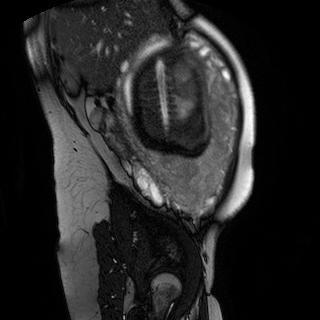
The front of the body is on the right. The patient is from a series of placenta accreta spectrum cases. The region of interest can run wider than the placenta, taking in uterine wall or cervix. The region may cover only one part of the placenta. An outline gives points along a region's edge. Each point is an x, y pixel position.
Sagittal MRI of the gravid uterus, BTFE (balanced gradient echo).
Position of the placenta accreta region of interest: outline (213, 73) (207, 74) (212, 137) (197, 160) (147, 149) (138, 142) (127, 115) (122, 114) (125, 136) (135, 155) (170, 211) (182, 217) (203, 216) (216, 203) (231, 168) (240, 122) (237, 102) (228, 84).
The region takes up about 6% of the picture's area.